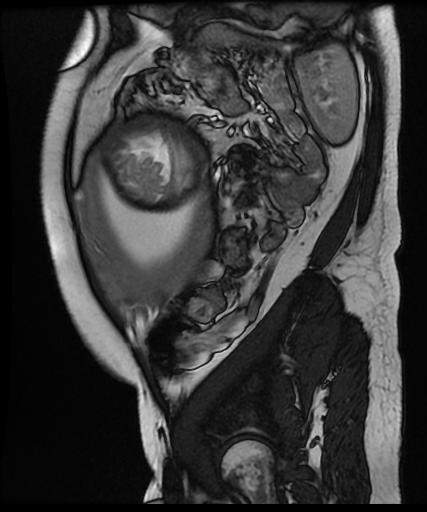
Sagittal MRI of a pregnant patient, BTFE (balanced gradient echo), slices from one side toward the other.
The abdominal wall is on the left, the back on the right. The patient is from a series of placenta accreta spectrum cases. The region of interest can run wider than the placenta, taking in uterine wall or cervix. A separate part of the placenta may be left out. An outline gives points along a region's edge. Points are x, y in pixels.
Image 1: placental region of interest, outline (94, 147) (101, 209) (126, 260) (142, 269) (152, 270) (174, 259) (188, 242) (209, 172) (213, 231) (186, 290) (155, 312) (116, 314) (85, 253) (74, 207) (85, 162).
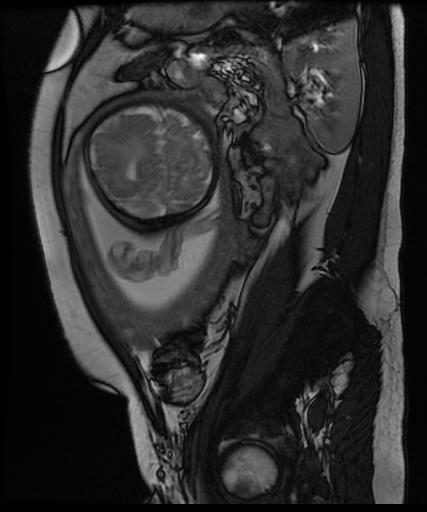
Image 2: region of interest, outline (78, 133) (79, 191) (91, 242) (101, 268) (125, 302) (141, 310) (165, 308) (202, 276) (215, 241) (222, 168) (227, 171) (234, 213) (233, 250) (213, 301) (201, 318) (161, 335) (156, 348) (137, 350) (116, 332) (85, 276) (69, 234) (62, 187).
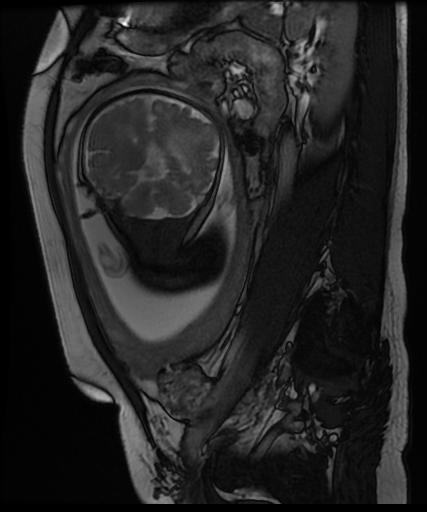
Image 3: region of interest, outline (79, 114) (69, 145) (71, 193) (91, 267) (114, 314) (133, 334) (152, 345) (164, 344) (193, 327) (224, 286) (234, 257) (236, 236) (236, 191) (232, 170) (235, 149) (240, 166) (250, 219) (252, 254) (232, 317) (214, 343) (200, 355) (165, 366) (146, 381) (118, 357) (105, 334) (76, 257) (60, 194) (57, 161) (63, 131) (71, 117).
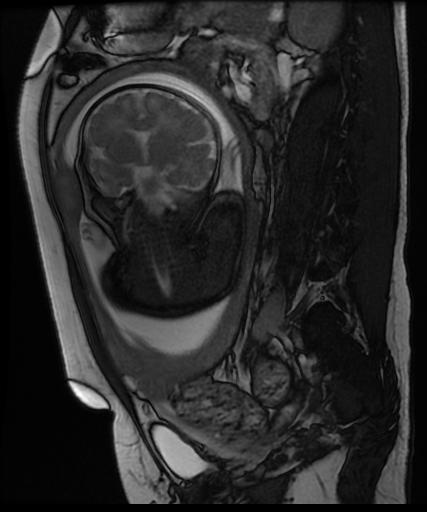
Image 4: region of interest, outline (60, 156) (75, 181) (79, 195) (78, 231) (89, 275) (116, 331) (124, 343) (137, 352) (168, 356) (192, 355) (216, 332) (240, 272) (247, 242) (250, 206) (261, 201) (245, 310) (231, 348) (210, 370) (200, 376) (178, 382) (168, 393) (157, 399) (143, 398) (132, 391) (121, 380) (109, 357) (76, 267) (50, 180) (49, 168).
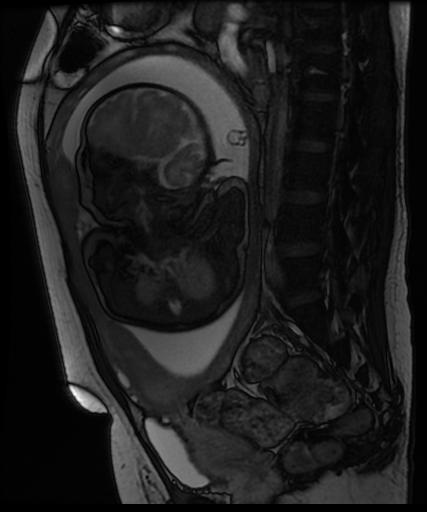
Image 5: region of interest, outline (61, 157) (72, 168) (76, 204) (74, 225) (85, 275) (107, 320) (136, 339) (156, 364) (173, 374) (194, 377) (207, 371) (199, 391) (175, 414) (155, 414) (133, 400) (114, 376) (90, 329) (72, 281) (64, 237) (49, 200) (47, 169).
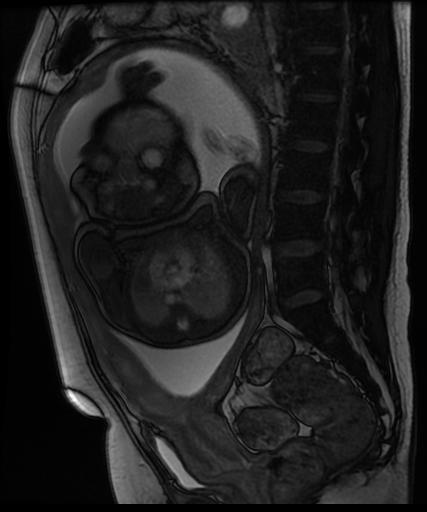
Image 6: region of interest, outline (100, 55) (101, 84) (86, 90) (72, 102) (50, 149) (53, 170) (69, 210) (71, 260) (102, 321) (165, 394) (192, 397) (212, 378) (223, 388) (217, 411) (245, 448) (249, 463) (197, 471) (182, 462) (166, 437) (133, 415) (112, 389) (98, 364) (91, 333) (63, 270) (43, 208) (36, 160) (43, 127) (52, 106) (74, 85) (92, 59).
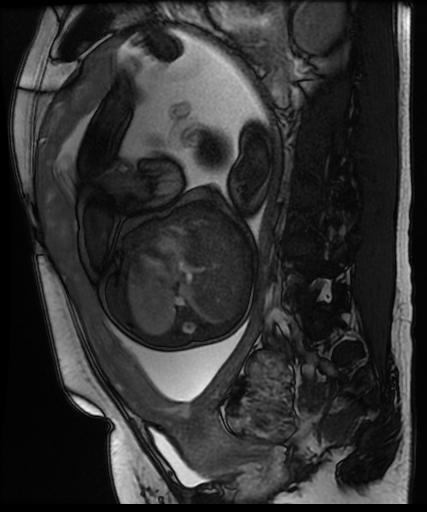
Image 7: region of interest, outline (112, 42) (110, 79) (59, 143) (51, 179) (67, 208) (76, 260) (109, 336) (163, 397) (190, 402) (205, 391) (244, 337) (255, 313) (256, 338) (218, 407) (237, 448) (227, 458) (209, 464) (194, 466) (161, 428) (135, 412) (102, 372) (79, 312) (44, 244) (37, 218) (34, 174) (49, 109) (97, 46).
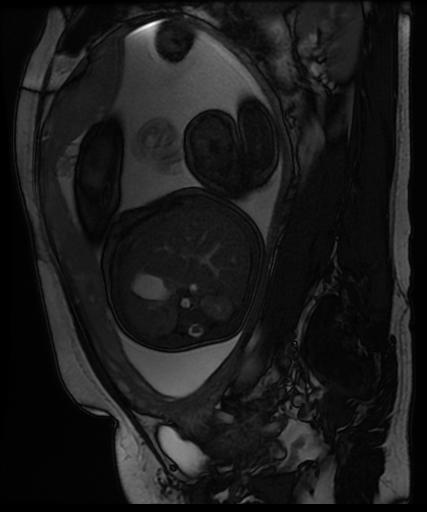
Image 8: region of interest, outline (121, 26) (119, 78) (113, 100) (57, 158) (57, 184) (74, 225) (93, 255) (105, 310) (120, 347) (133, 368) (160, 395) (189, 396) (239, 350) (242, 362) (233, 379) (211, 413) (195, 423) (159, 418) (139, 411) (116, 391) (95, 354) (64, 280) (43, 216) (39, 190) (40, 154) (50, 107) (57, 94) (79, 77) (92, 48).
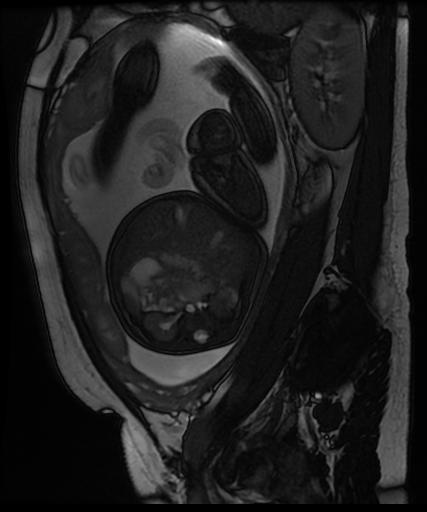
Image 9: region of interest, outline (108, 36) (108, 86) (104, 114) (66, 143) (60, 170) (64, 196) (99, 258) (101, 296) (118, 328) (129, 368) (162, 389) (184, 387) (205, 375) (234, 347) (230, 365) (212, 386) (212, 396) (190, 413) (183, 409) (174, 415) (138, 403) (120, 385) (99, 355) (71, 299) (58, 238) (46, 206) (44, 157) (48, 119) (59, 91) (76, 65) (93, 45).
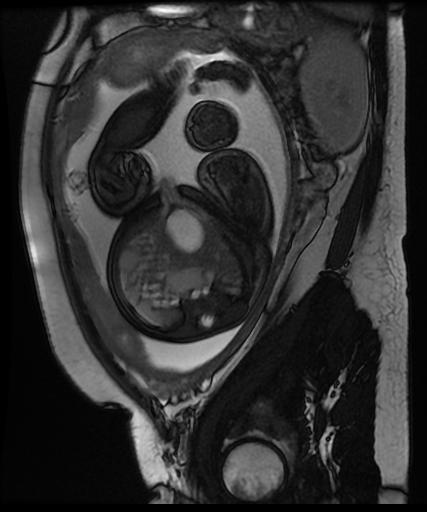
Image 10: region of interest, outline (180, 25) (215, 32) (221, 36) (219, 47) (202, 52) (177, 47) (135, 83) (120, 85) (107, 77) (99, 77) (93, 87) (86, 123) (64, 152) (60, 168) (62, 197) (82, 239) (98, 285) (118, 318) (134, 333) (146, 365) (179, 382) (160, 395) (138, 385) (118, 370) (85, 310) (60, 230) (49, 154) (54, 112) (62, 92) (80, 77) (109, 41) (133, 28).
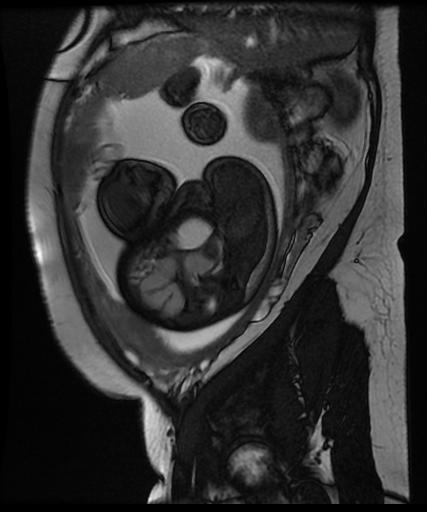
Image 11: region of interest, outline (171, 31) (196, 31) (189, 33) (207, 35) (225, 51) (227, 58) (212, 54) (193, 55) (175, 73) (139, 96) (117, 98) (104, 95) (79, 172) (75, 208) (84, 254) (102, 285) (109, 306) (135, 316) (167, 349) (190, 358) (186, 371) (173, 389) (162, 390) (141, 373) (111, 340) (85, 294) (69, 241) (60, 180) (60, 152) (61, 122) (75, 93) (94, 67) (128, 44).
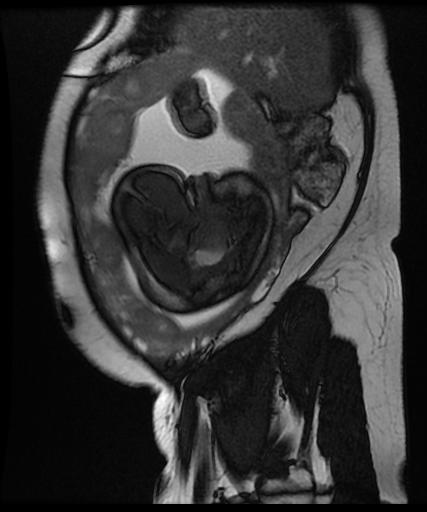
Image 12: region of interest, outline (170, 49) (191, 53) (204, 66) (135, 109) (126, 157) (107, 173) (92, 202) (119, 244) (118, 267) (134, 300) (176, 328) (178, 352) (162, 356) (129, 341) (104, 309) (77, 236) (68, 171) (73, 128) (87, 93) (111, 74).